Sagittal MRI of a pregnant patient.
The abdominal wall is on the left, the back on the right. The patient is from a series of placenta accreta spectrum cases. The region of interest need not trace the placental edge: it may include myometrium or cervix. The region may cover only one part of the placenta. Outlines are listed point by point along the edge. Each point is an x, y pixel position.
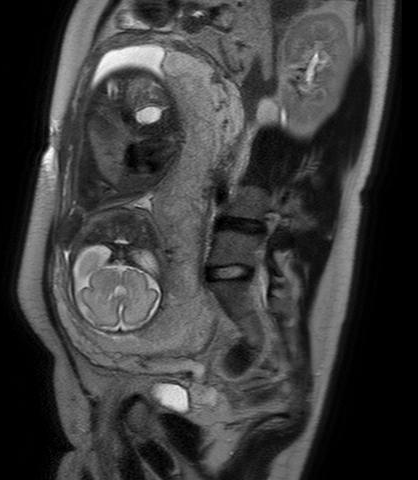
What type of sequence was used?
Single-shot TSE.
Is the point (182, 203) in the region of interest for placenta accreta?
Yes.
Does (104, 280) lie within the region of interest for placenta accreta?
No, it is outside.
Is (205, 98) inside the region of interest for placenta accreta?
Yes, it lies within the region.
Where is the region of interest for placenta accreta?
Region of interest for placenta accreta: outline 185,36 238,86 246,122 207,180 208,221 200,254 213,333 188,373 162,376 109,363 131,350 167,305 171,244 155,197 178,167 187,131 164,68 166,51.